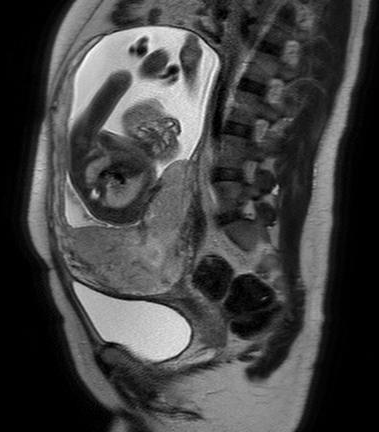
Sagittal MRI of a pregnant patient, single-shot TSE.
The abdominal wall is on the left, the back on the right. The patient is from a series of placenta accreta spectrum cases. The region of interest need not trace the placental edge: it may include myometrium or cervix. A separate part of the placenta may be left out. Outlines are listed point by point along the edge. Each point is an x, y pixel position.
Measurements: From top to bottom the region of interest for placenta accreta covers roughly 40% of the picture. It fills about 8% of the picture.
Region of interest for placenta accreta: outline 185,160 196,161 187,271 192,288 214,303 222,323 202,331 177,309 145,298 112,297 80,282 68,269 53,225 59,214 73,228 139,227 166,166.